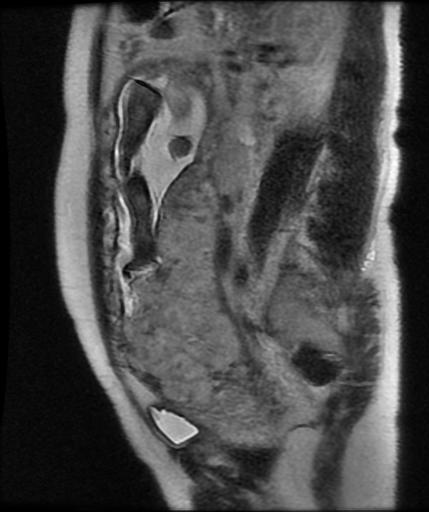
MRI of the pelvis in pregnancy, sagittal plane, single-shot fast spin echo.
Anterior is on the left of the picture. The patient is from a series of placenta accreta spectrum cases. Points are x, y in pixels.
Maternal bowel: (245, 51).
Paraspinal muscle: (353, 154).
Placenta: (191, 181) and (227, 379).
Iliopsoas muscle: (282, 186).
Gluteal muscle: (340, 233).
Hip bone: (292, 281).
Subcutaneous fat: (367, 460).